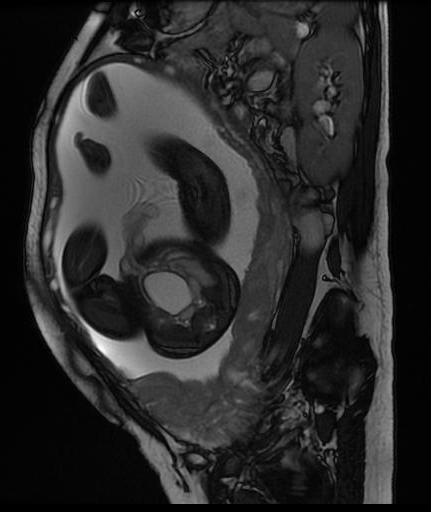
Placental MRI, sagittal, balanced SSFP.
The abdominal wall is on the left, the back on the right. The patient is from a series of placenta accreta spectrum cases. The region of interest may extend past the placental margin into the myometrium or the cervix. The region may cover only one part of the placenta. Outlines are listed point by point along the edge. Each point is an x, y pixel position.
Position of the region of interest for placenta accreta: outline 244,143 257,145 272,166 292,235 289,259 263,346 267,396 245,431 215,447 196,447 177,441 147,415 122,379 160,372 213,384 222,375 262,218 259,179.
The region is at most about 20% as thick as it is long. From top to bottom the region covers roughly 60% of the picture.